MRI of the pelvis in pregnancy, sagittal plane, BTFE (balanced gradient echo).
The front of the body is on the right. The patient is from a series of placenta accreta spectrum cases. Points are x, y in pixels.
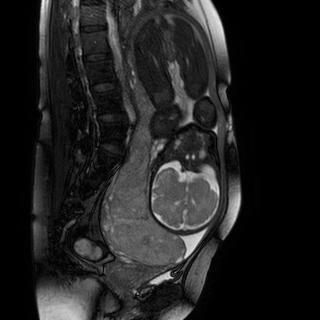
Position of the maternal vertebral body: (92, 17) and (110, 102).
Position of the fetal limb: (187, 48).
Position of the fetal face or neck: (192, 145).
Position of the fetal brain: (195, 198).
Position of the placenta: (126, 209).
Position of the pubic bone: (159, 298).